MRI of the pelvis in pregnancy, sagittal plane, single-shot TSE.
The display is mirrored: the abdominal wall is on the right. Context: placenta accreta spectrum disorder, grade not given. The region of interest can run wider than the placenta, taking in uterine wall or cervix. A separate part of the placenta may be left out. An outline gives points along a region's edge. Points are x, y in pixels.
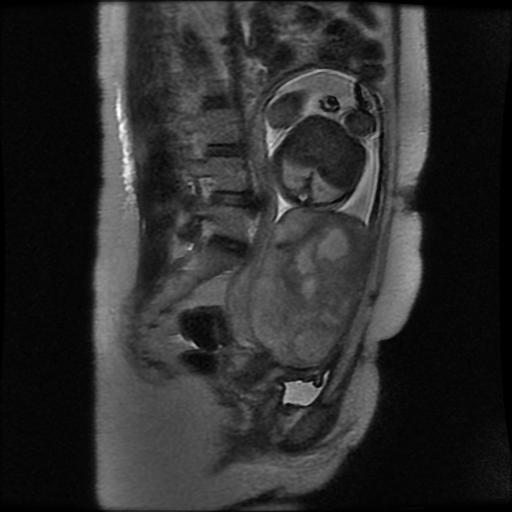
At its thickest the region of interest for placenta accreta measures about 60% of its long extent. It fills about 8% of the picture.
{"region of interest for placenta accreta": "outline 307,208 288,211 274,225 262,213 227,290 238,343 220,362 224,380 241,393 263,392 282,375 316,369 356,313 374,229"}